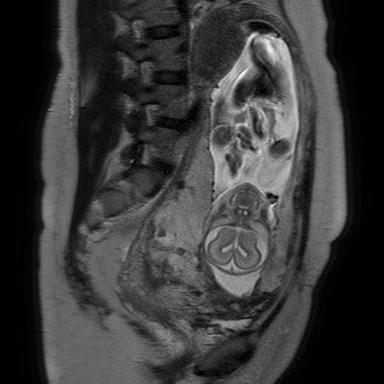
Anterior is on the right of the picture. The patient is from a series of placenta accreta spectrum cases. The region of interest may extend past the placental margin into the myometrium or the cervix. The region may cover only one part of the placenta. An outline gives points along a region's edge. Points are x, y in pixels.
Sagittal MRI of a pregnant patient, single-shot TSE.
Placental region of interest: outline (201, 121) (180, 167) (146, 218) (119, 280) (119, 292) (130, 308) (158, 316) (252, 315) (273, 299) (290, 262) (301, 187) (300, 158) (282, 201) (274, 244) (261, 280) (251, 295) (236, 298) (217, 284) (202, 255) (201, 232) (210, 208) (212, 159) (206, 127).
Measurements: The region spans about 50% of the picture's height. It fills about 10% of the picture.